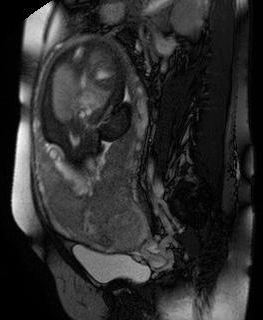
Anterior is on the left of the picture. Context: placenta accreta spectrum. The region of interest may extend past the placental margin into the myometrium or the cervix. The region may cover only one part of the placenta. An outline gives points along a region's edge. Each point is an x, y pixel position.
Sagittal MRI of a pregnant patient, balanced SSFP.
The placenta accreta region of interest spans about 45% of the picture's height. It fills about 11% of the picture.
Position of the placenta accreta region of interest: outline (141, 119) (146, 128) (135, 190) (138, 205) (147, 217) (150, 247) (138, 261) (131, 254) (90, 249) (55, 229) (43, 205) (33, 142) (37, 126) (44, 148) (64, 181) (71, 180) (79, 196) (93, 196) (111, 143).